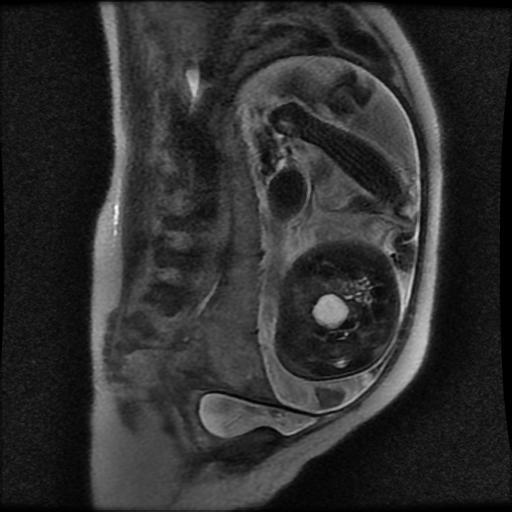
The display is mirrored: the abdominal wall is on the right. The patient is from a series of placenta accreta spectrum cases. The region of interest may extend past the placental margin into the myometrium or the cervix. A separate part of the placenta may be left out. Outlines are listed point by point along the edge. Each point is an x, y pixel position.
Sagittal MRI of the gravid uterus, single-shot turbo spin echo.
Placenta accreta region of interest: outline 232,107 225,131 233,180 230,240 217,289 181,342 169,376 175,390 218,389 276,402 258,353 258,218.
At its thickest the region measures about 25% of its long extent. From top to bottom the region covers roughly 60% of the picture.